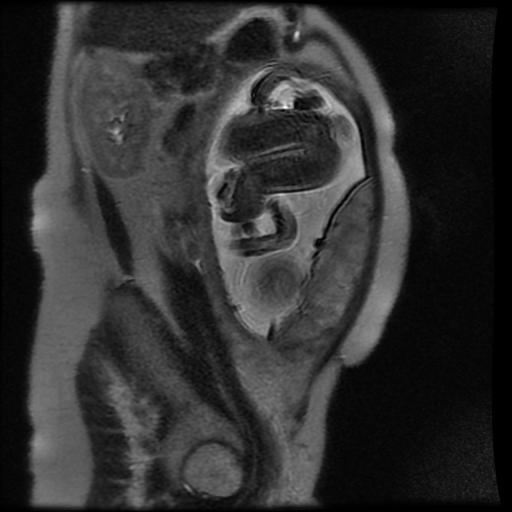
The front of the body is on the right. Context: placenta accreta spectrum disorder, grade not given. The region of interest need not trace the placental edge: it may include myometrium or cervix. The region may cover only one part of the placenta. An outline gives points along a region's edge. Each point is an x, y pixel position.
Sagittal MRI of a pregnant patient, single-shot turbo spin echo (ssh-TSE).
The placenta accreta region of interest spans about 35% of the picture's height. It fills about 3% of the picture.
Placenta accreta region of interest: outline (369, 177) (339, 209) (320, 243) (303, 308) (278, 344) (291, 355) (312, 354) (325, 346) (353, 299) (369, 231).